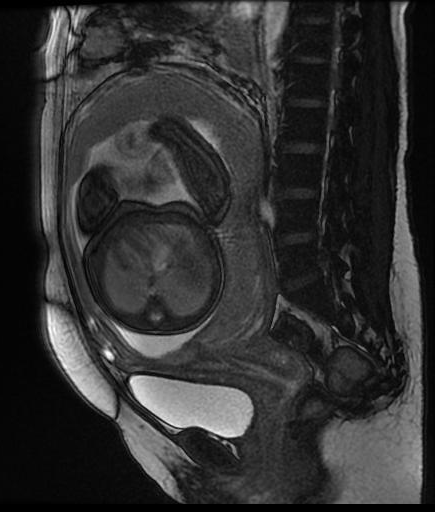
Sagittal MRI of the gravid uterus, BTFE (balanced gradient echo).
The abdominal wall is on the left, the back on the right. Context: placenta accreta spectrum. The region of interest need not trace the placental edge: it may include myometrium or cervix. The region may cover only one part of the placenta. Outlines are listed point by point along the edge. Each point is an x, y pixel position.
At its thickest the region of interest for placenta accreta measures about 20% of its long extent. From top to bottom the region covers roughly 65% of the picture.
Region of interest for placenta accreta: outline 166,63 220,77 262,125 262,187 257,208 266,224 272,255 274,305 269,335 306,360 311,372 298,390 267,396 155,372 162,357 202,331 225,296 224,243 235,210 234,189 222,143 210,122 191,115 143,119 97,143 66,189 60,178 65,131 79,103 122,70.